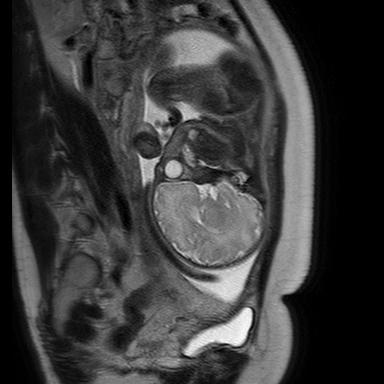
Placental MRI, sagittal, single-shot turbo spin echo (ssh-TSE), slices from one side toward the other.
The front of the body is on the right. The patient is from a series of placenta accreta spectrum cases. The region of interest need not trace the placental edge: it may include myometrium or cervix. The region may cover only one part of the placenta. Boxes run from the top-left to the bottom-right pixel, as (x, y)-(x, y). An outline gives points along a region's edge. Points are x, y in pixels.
Image 1: placenta accreta region of interest, outline (139, 200) (133, 201) (136, 227) (145, 259) (175, 311) (202, 319) (226, 317) (233, 312) (235, 308) (204, 295) (188, 285) (168, 262) (145, 224).
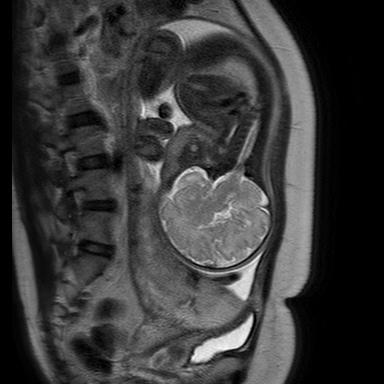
Image 2: region of interest, outline (134, 153) (130, 234) (133, 283) (143, 321) (129, 342) (129, 355) (151, 368) (172, 368) (191, 343) (230, 329) (243, 316) (247, 302) (230, 298) (179, 266) (163, 249) (148, 215) (152, 194).
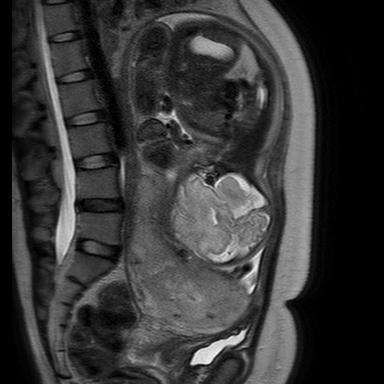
Image 3: region of interest, outline (131, 161) (125, 261) (142, 320) (132, 341) (135, 353) (173, 363) (247, 316) (253, 302) (226, 275) (189, 260) (166, 242) (157, 230) (160, 182).
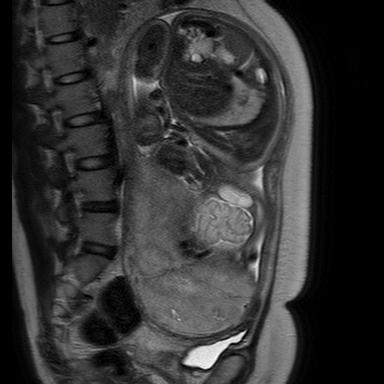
Image 4: region of interest, outline (141, 159) (125, 161) (123, 269) (140, 304) (146, 332) (180, 346) (231, 332) (251, 316) (257, 295) (255, 275) (225, 255) (197, 261) (183, 255) (177, 233) (187, 191) (175, 176).
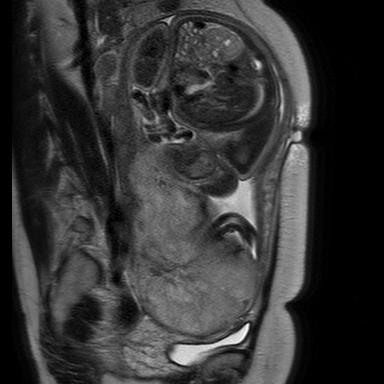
Image 5: region of interest, outline (137, 141) (118, 144) (116, 155) (129, 208) (129, 269) (146, 321) (174, 337) (215, 337) (254, 303) (257, 271) (252, 256) (204, 234) (193, 187) (169, 179) (149, 147).
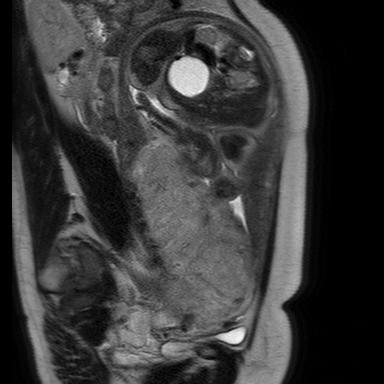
Image 6: region of interest, box (125, 139)-(254, 339).
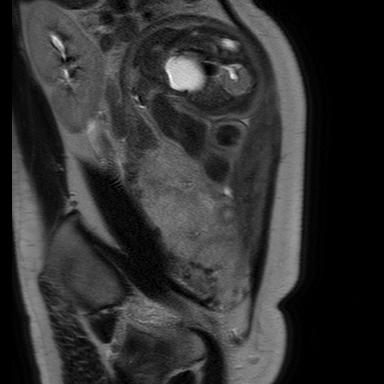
Image 7: region of interest, outline (166, 138) (133, 155) (128, 174) (154, 220) (174, 279) (201, 302) (225, 308) (244, 296) (248, 272) (232, 203).